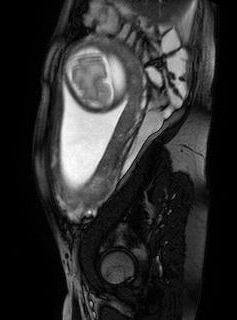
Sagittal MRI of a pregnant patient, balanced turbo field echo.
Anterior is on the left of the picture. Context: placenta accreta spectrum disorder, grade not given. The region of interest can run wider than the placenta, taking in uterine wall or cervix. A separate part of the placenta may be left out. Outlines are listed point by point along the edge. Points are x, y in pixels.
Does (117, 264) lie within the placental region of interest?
No, it is outside.
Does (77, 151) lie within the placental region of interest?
No, it lies outside the region.
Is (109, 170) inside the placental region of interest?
Yes, it lies within the region.
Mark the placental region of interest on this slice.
Placental region of interest: outline (110, 38) (133, 50) (143, 67) (147, 93) (139, 124) (129, 146) (120, 178) (101, 204) (97, 214) (83, 217) (80, 221) (65, 213) (59, 202) (61, 199) (78, 197) (94, 178) (113, 138) (131, 92) (132, 68) (123, 55) (111, 45).